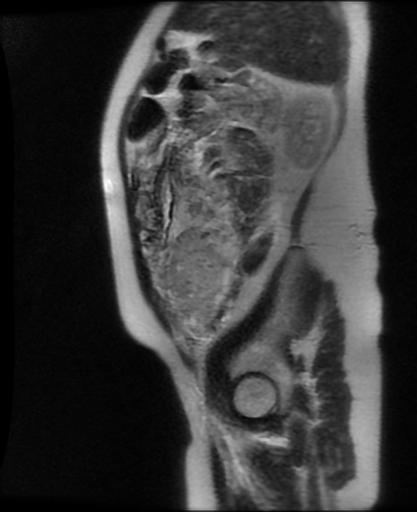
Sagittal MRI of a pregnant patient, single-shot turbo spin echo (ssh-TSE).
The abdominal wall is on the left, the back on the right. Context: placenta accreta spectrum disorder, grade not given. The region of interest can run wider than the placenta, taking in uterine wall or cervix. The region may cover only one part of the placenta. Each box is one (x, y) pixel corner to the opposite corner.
Placental region of interest: box (161, 138) to (239, 333).
- The region spans about 40% of the picture's height.
- It takes up about 5% of the picture's area.